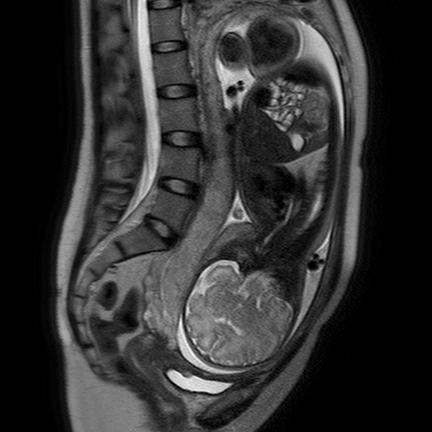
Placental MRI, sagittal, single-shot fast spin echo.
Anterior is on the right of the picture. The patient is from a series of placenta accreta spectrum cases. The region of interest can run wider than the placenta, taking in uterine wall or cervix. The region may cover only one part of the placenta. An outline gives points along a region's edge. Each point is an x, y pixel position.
- At its thickest the placental region of interest measures about 10% of its long extent.
Placental region of interest: outline 228,11 210,26 201,39 200,85 211,151 204,187 190,226 180,242 148,264 144,319 149,331 137,337 127,351 134,365 144,372 153,372 172,361 186,368 175,339 183,297 194,270 228,209 231,193 229,153 220,95 211,60 216,38.